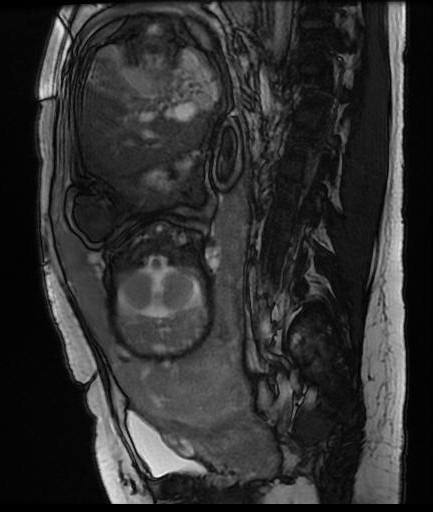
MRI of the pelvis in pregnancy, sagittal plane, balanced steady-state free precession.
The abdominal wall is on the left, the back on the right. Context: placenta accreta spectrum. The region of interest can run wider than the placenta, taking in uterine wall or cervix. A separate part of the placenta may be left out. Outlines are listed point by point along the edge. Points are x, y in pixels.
Placental region of interest: outline 63,164 65,223 94,269 111,336 125,359 161,363 187,359 207,339 221,202 246,180 238,337 242,372 270,431 266,465 221,468 186,454 128,403 71,296 52,234 54,181.
The region takes up about 10% of the picture's area.